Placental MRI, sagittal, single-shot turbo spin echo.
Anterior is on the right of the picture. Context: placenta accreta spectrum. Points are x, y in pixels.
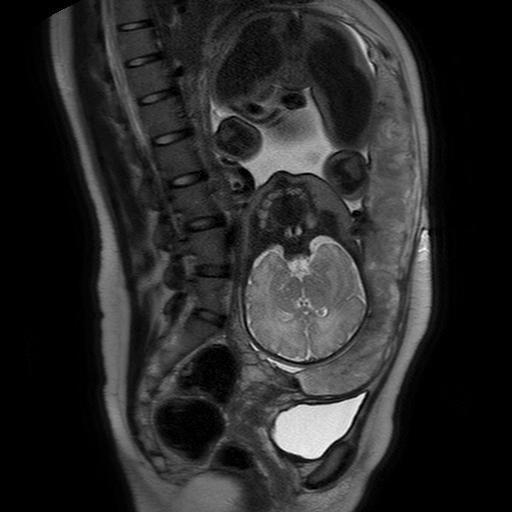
Fetal limb: (348, 94).
Amniotic fluid: (307, 155).
Fetal brain: (334, 283) and (280, 326).